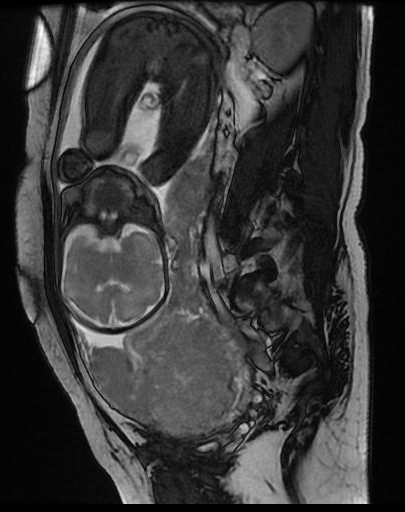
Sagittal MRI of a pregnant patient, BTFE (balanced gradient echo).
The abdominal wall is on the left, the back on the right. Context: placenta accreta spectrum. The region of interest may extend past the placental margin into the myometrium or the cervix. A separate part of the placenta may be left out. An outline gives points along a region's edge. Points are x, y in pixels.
At its thickest the region of interest for placenta accreta measures about 40% of its long extent.
Position of the region of interest for placenta accreta: outline (210, 152) (197, 266) (212, 311) (247, 365) (248, 385) (233, 424) (214, 435) (180, 437) (116, 411) (90, 378) (88, 356) (93, 345) (122, 348) (167, 304) (173, 288) (168, 193).